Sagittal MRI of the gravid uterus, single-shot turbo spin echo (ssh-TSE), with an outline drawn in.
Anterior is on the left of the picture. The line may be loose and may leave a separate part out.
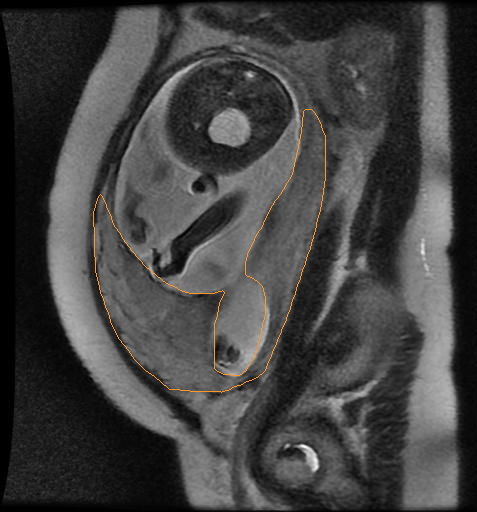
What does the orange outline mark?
The placenta accreta region of interest. It spans about 55% of the picture's height.